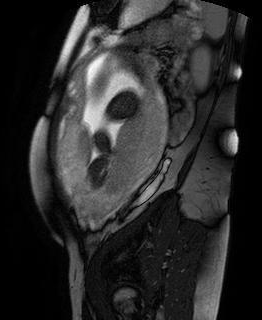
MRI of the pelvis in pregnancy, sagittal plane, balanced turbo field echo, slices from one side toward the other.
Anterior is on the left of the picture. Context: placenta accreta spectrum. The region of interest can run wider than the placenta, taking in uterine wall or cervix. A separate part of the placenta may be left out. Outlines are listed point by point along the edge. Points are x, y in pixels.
Image 1: placental region of interest, outline 153,88 161,92 167,115 162,152 138,187 120,204 103,217 85,218 71,203 58,177 55,146 59,126 66,116 84,125 89,150 85,187 94,193 103,190 112,176 121,129 137,112 145,92.
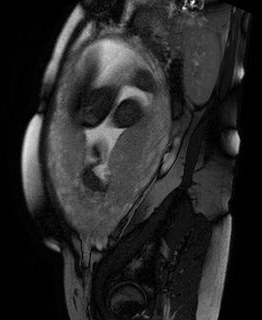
Image 2: region of interest, outline 162,101 169,105 167,145 154,175 99,249 64,215 48,176 46,135 57,102 67,123 83,137 78,186 89,195 101,195 108,188 112,148 119,135 139,123 151,105.
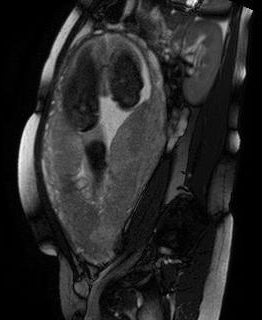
Image 3: region of interest, outline 156,98 164,98 167,143 119,233 114,259 98,266 68,242 42,179 48,121 59,110 65,124 79,135 81,163 72,179 78,193 99,213 107,193 115,133 127,116.
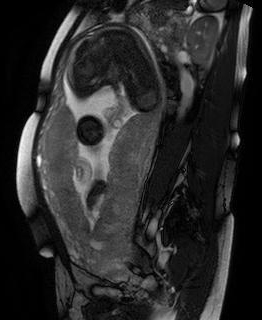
Image 4: region of interest, outline 63,106 70,108 75,124 73,183 90,231 100,218 111,170 109,157 118,133 131,117 162,107 138,205 131,255 125,262 125,282 118,284 92,275 71,259 46,202 36,173 35,149 49,113.
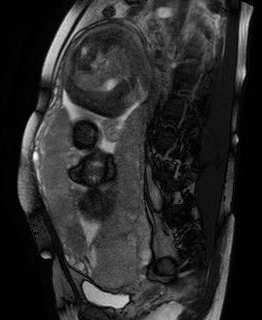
Image 5: region of interest, outline 141,102 149,102 143,135 145,202 152,230 149,262 128,286 102,290 66,261 40,194 32,162 34,141 43,121 62,107 71,131 66,179 90,251 115,206 116,149 128,117.
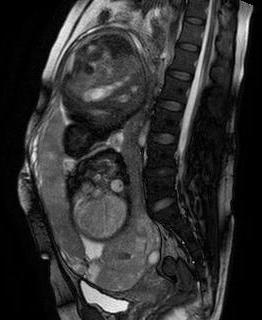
Image 6: region of interest, outline 55,93 63,124 62,179 67,212 81,241 84,259 94,263 104,258 106,246 130,221 131,179 121,147 125,126 148,106 138,139 146,214 157,224 159,234 155,267 172,285 159,303 104,293 74,273 61,255 31,171 28,148 34,127.
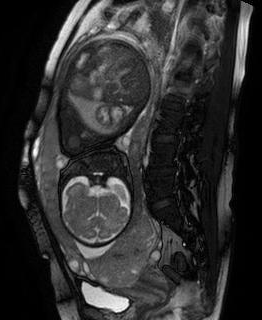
Image 7: region of interest, outline 51,103 55,103 59,134 55,158 57,213 63,230 77,250 85,259 93,260 107,253 130,224 134,212 132,145 137,125 144,115 150,114 143,147 141,178 146,211 156,220 161,234 160,258 156,265 173,284 173,293 165,303 151,307 129,294 102,286 72,272 44,214 30,155.
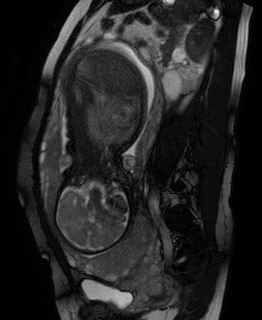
Image 8: region of interest, outline 59,128 59,179 54,200 53,224 63,243 85,259 96,257 104,255 128,239 138,212 146,215 150,223 152,235 142,263 127,281 114,284 70,266 66,255 54,239 44,206 39,163 41,143.